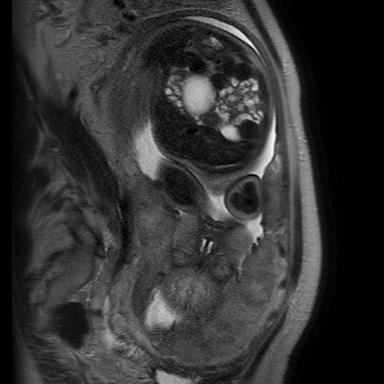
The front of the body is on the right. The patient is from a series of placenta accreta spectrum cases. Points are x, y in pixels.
Sagittal MRI of a pregnant patient, single-shot turbo spin echo.
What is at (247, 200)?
Fetal limb.
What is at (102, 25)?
Maternal bowel.
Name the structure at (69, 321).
Rectum or sigmoid colon.
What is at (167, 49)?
Fetal trunk.